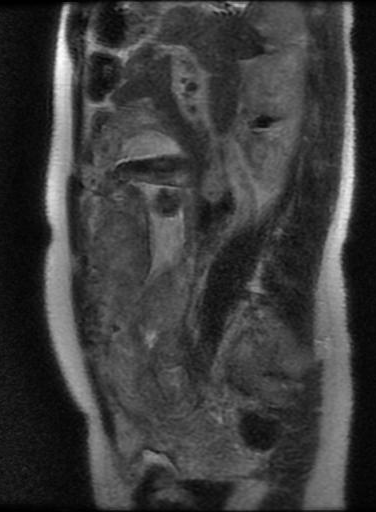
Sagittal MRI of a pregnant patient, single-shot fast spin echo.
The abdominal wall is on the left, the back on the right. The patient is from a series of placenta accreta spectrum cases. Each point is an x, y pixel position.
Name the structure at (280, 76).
Maternal kidney.
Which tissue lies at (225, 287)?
Iliopsoas muscle.
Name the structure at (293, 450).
Gluteal muscle.
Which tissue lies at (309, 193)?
Paraspinal muscle.